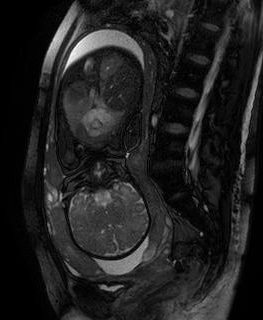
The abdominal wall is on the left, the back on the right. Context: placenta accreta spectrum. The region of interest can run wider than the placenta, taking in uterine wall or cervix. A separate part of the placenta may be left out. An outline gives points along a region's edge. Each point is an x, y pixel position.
Placental MRI, sagittal, balanced SSFP.
Region of interest for placenta accreta: outline 51,130 55,130 55,155 61,173 57,197 62,206 68,237 107,275 115,276 134,272 149,245 152,214 147,194 128,163 129,155 146,136 147,175 170,220 170,246 165,259 172,274 166,283 153,287 136,282 96,281 70,272 50,240 43,204 43,163 47,136.
The region fills about 7% of the picture.